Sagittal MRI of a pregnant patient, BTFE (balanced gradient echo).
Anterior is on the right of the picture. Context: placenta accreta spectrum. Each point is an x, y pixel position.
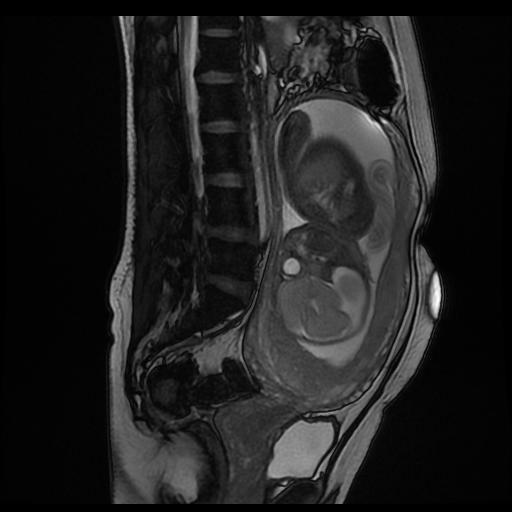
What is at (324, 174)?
Fetal trunk.
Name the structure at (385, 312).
Placenta.
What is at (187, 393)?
Rectum or sigmoid colon.